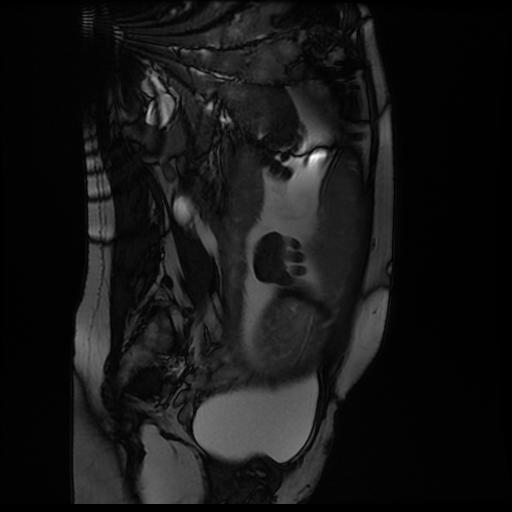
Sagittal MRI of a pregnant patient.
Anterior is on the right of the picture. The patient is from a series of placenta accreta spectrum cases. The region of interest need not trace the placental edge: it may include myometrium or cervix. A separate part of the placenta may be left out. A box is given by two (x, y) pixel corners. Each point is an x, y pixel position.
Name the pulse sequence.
BTFE (balanced gradient echo).
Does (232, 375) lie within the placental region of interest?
No, it lies outside the region.
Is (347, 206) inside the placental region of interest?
Yes.
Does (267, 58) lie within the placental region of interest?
No, it lies outside the region.
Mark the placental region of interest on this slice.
Placental region of interest: box (310, 149)-(366, 308).